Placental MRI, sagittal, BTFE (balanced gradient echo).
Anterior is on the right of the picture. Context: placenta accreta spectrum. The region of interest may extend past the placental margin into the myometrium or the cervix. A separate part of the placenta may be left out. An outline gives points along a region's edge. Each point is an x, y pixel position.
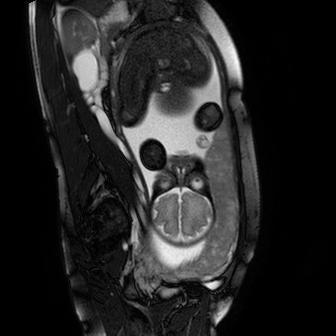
The placenta accreta region of interest fills about 4% of the picture. From top to bottom the region covers roughly 50% of the picture.
{"placenta accreta region of interest": "outline (227, 117) (217, 129) (207, 154) (208, 175) (216, 200) (216, 219) (212, 231) (200, 252) (179, 266) (160, 270) (162, 277) (168, 280) (210, 281) (220, 277) (232, 263) (239, 232) (239, 197)"}